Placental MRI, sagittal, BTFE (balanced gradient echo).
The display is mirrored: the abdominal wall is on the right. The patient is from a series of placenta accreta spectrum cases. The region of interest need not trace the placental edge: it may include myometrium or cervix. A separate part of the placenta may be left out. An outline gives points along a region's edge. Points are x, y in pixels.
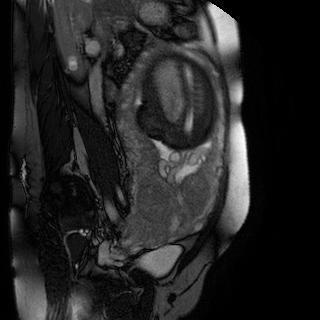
The region of interest for placenta accreta spans about 55% of the picture's height. It takes up about 8% of the picture's area.
{"region of interest for placenta accreta": "outline 132,71 124,81 116,119 131,194 131,209 122,234 127,248 135,252 179,240 202,227 214,203 221,154 179,186 168,183 158,169 155,146 139,134 132,119"}